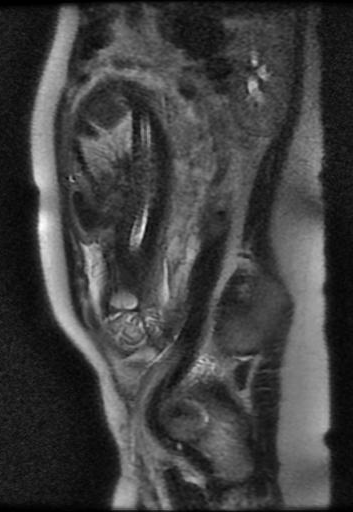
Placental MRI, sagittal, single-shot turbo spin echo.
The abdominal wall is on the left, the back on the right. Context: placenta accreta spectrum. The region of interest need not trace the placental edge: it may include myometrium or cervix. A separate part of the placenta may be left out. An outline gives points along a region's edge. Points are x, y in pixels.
Region of interest for placenta accreta: outline 122,63 145,64 181,76 204,103 215,171 193,221 190,267 178,306 167,247 176,166 170,126 156,95 120,74.
The region takes up about 4% of the picture's area.